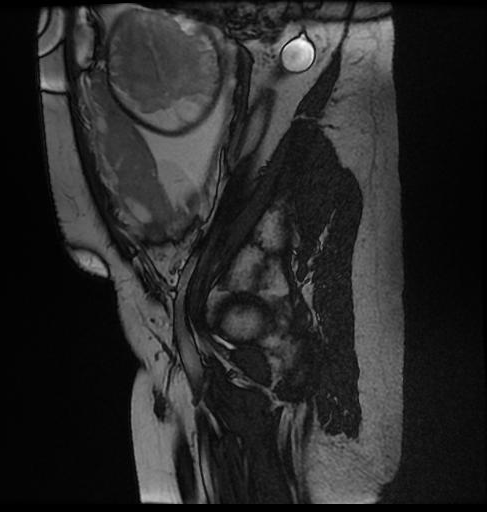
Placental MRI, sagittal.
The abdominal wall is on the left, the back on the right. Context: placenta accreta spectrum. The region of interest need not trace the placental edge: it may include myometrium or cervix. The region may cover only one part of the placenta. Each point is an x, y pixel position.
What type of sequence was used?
Balanced SSFP.
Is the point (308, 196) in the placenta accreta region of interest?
No, it is outside.
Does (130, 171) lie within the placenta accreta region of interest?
Yes, it is inside.